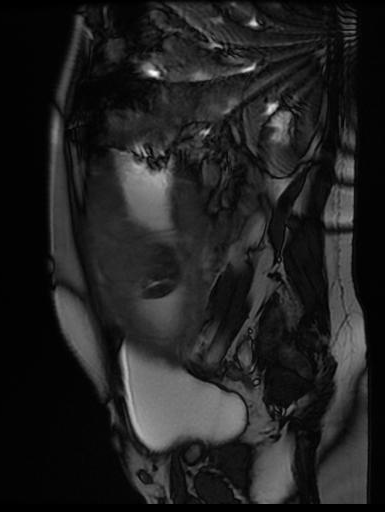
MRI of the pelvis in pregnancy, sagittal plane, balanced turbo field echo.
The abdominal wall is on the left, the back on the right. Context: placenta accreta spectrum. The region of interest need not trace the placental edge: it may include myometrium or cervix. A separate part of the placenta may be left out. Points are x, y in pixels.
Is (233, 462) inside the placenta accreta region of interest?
No, it lies outside the region.
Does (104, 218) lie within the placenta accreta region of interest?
Yes, it is inside.